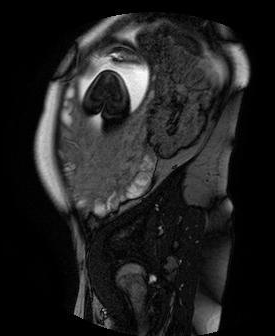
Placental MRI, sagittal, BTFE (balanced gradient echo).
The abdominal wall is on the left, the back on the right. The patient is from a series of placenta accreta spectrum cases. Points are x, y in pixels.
Position of the maternal bowel: (179, 40) and (187, 131).
Position of the amniotic fluid: (102, 63).
Position of the placenta: (65, 146).
Position of the iliopsoas muscle: (147, 209).
Position of the hip or thigh muscle: (103, 273).